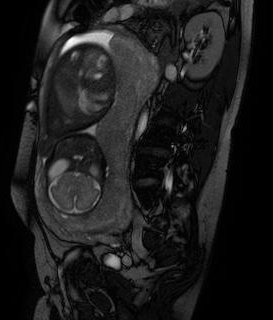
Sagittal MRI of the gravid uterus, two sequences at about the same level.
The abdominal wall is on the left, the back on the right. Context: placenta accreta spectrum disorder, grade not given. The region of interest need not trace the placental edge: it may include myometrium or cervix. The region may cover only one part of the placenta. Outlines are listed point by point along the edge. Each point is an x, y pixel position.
Image 1, balanced turbo field echo: placenta accreta region of interest, outline 122,24 159,59 158,86 143,107 132,144 130,221 119,240 112,243 66,241 59,234 64,223 90,215 105,194 108,166 97,129 118,98 111,38.
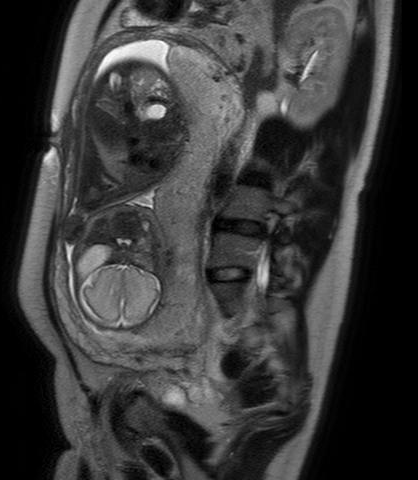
Image 2, single-shot turbo spin echo: region of interest, outline 186,32 214,51 238,81 245,102 244,118 214,170 201,217 196,268 204,300 204,339 182,371 113,365 116,349 144,338 162,315 167,299 173,267 172,241 160,217 157,194 191,146 189,103 170,66 174,42.